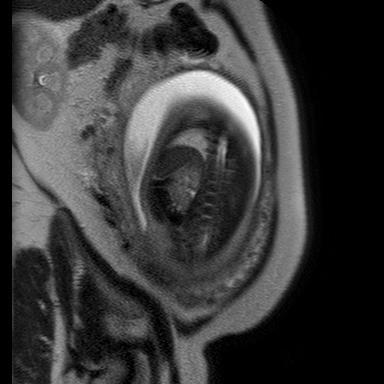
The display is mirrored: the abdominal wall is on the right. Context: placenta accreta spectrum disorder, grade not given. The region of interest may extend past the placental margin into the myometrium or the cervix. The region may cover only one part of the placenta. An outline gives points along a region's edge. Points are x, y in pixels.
Sagittal MRI of the gravid uterus, single-shot turbo spin echo (ssh-TSE).
{"placental region of interest": "outline 174,59 152,60 119,87 96,119 94,143 99,174 105,195 136,262 142,257 141,240 123,172 122,135 145,86 188,66"}
The region takes up about 4% of the picture's area. It is at most about 15% as thick as it is long.